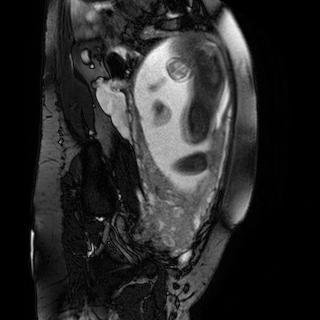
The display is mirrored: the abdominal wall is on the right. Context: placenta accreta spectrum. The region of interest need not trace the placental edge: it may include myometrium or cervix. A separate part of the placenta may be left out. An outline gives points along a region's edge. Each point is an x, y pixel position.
Placental MRI, sagittal, balanced steady-state free precession.
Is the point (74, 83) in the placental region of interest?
No, it lies outside the region.
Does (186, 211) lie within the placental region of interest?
Yes.
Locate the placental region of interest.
Placental region of interest: outline (130, 94) (127, 94) (127, 100) (131, 133) (141, 176) (149, 187) (148, 212) (140, 221) (136, 234) (143, 239) (151, 239) (176, 254) (186, 250) (216, 196) (226, 147) (227, 114) (217, 136) (209, 168) (193, 190) (183, 193) (172, 186) (157, 169) (143, 142).